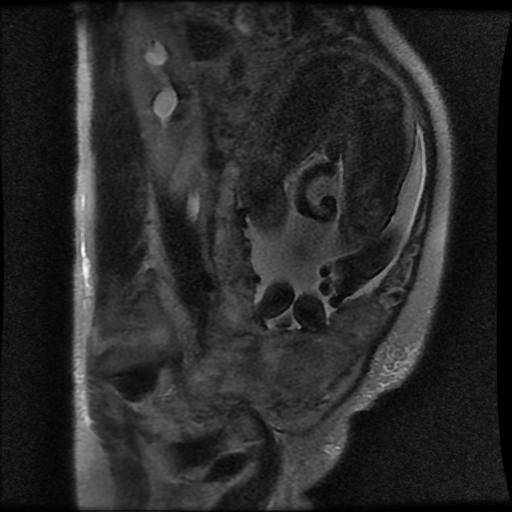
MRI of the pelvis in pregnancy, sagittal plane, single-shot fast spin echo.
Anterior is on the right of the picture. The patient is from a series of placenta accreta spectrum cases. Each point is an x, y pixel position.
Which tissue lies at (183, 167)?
Iliopsoas muscle.
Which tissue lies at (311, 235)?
Amniotic fluid.
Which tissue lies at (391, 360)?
Subcutaneous fat.
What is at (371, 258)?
Fetal limb.
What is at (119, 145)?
Paraspinal muscle.